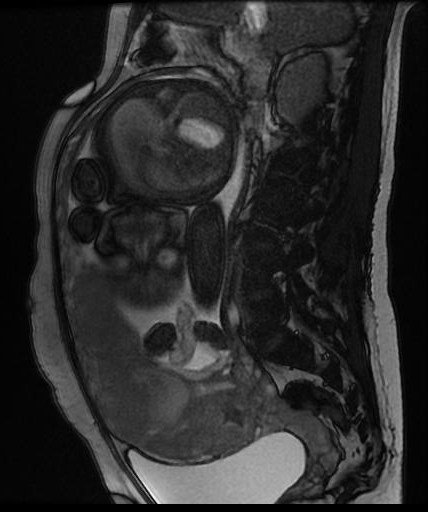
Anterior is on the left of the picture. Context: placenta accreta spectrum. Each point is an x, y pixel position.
MRI of the pelvis in pregnancy, sagittal plane, BTFE (balanced gradient echo).
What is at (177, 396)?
Placenta.
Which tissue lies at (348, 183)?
Paraspinal muscle.
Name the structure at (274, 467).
Maternal bladder.
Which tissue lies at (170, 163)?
Fetal trunk.
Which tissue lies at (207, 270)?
Fetal limb.